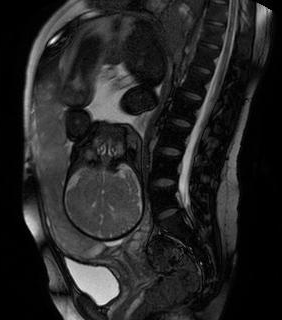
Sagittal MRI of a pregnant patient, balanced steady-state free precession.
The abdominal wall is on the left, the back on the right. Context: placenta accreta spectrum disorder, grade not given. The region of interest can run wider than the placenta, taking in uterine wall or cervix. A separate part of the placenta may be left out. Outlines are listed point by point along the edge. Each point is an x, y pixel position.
Position of the placenta accreta region of interest: outline (57, 72) (61, 123) (66, 141) (66, 166) (60, 184) (60, 202) (65, 217) (86, 240) (108, 247) (122, 244) (151, 266) (153, 274) (147, 282) (140, 285) (125, 284) (107, 266) (73, 259) (59, 248) (46, 222) (32, 149) (30, 117) (36, 88) (41, 80).
- At its thickest the region measures about 15% of its long extent.